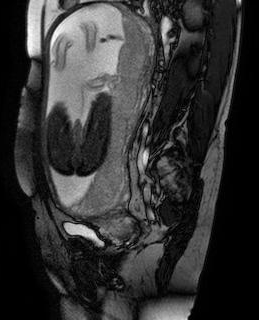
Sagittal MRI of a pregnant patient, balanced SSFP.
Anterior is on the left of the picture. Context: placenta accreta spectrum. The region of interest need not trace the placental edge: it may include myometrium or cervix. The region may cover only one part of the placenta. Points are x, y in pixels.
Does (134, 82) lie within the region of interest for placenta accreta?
Yes, it is inside.
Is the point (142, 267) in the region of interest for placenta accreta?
No, it lies outside the region.
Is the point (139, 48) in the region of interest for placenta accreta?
Yes, it lies within the region.